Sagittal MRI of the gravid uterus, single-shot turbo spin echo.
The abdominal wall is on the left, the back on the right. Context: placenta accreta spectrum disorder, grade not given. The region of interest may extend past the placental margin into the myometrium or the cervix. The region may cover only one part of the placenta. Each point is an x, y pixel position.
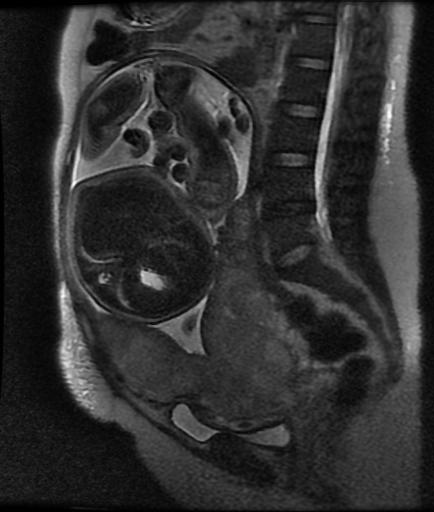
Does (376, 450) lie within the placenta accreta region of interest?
No, it lies outside the region.
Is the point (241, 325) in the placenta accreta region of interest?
Yes, it is inside.
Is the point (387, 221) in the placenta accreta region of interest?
No, it is outside.